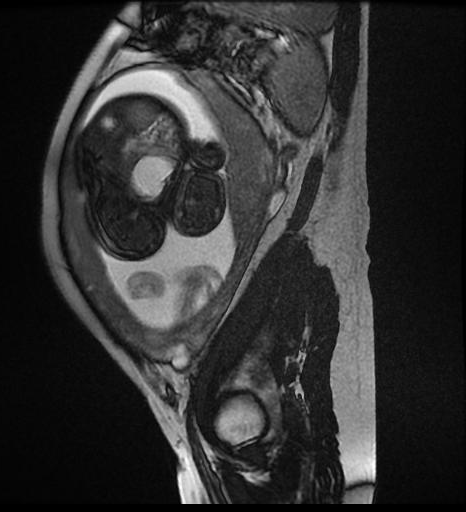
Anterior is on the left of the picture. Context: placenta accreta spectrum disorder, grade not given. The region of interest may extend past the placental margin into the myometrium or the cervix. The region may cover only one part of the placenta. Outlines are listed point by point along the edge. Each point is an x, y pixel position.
Sagittal MRI of a pregnant patient, balanced turbo field echo.
- The placenta accreta region of interest takes up about 6% of the picture's area.
Placenta accreta region of interest: outline (192, 74) (212, 78) (252, 112) (280, 155) (286, 176) (280, 204) (260, 232) (228, 305) (195, 358) (181, 370) (120, 342) (93, 304) (68, 249) (62, 187) (64, 167) (72, 159) (96, 251) (118, 296) (138, 322) (157, 332) (170, 332) (203, 311) (231, 271) (237, 235) (230, 199) (230, 145) (209, 97) (190, 82).